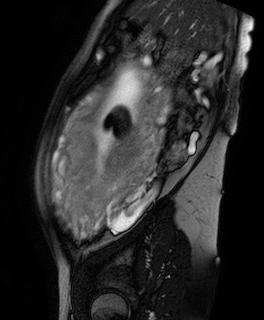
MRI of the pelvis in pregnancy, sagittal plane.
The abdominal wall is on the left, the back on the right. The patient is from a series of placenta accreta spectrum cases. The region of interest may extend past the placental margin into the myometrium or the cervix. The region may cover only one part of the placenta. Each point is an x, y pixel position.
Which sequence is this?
Balanced turbo field echo.
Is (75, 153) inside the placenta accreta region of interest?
Yes, it is inside.
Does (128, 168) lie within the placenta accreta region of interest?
Yes, it lies within the region.